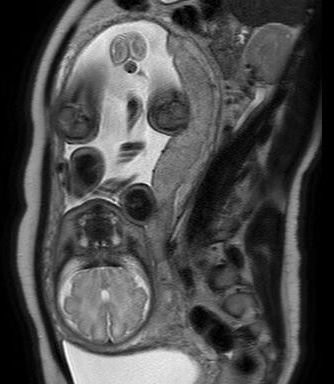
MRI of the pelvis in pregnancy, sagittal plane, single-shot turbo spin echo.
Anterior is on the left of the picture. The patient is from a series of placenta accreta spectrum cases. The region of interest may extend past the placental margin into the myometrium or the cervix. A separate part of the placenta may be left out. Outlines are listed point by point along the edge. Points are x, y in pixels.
Position of the placental region of interest: outline 182,31 200,49 210,66 221,102 214,142 167,244 185,304 182,325 143,346 145,333 155,313 157,291 155,254 149,234 160,207 153,188 153,172 171,139 185,130 189,114 186,86 175,58 168,50 169,34.
Measurements: From top to bottom the region covers roughly 80% of the picture.